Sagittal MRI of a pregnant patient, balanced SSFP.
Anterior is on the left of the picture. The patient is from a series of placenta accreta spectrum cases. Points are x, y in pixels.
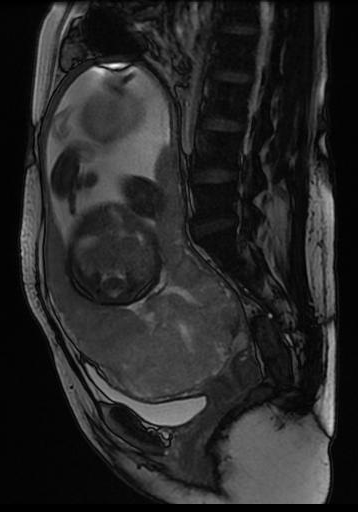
Maternal bowel: (108, 36).
Maternal vertebral body: (234, 52) and (215, 202).
Amniotic fluid: (67, 128).
Placenta: (83, 322).
Subcutaneous fat: (265, 477).